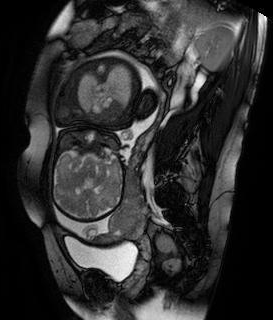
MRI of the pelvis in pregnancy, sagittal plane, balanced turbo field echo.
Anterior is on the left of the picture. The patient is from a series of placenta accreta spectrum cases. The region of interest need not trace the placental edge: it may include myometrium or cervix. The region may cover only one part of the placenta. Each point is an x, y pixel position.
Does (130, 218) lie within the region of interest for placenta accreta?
Yes, it lies within the region.
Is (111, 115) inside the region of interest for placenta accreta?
No, it lies outside the region.
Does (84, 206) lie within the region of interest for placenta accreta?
No, it is outside.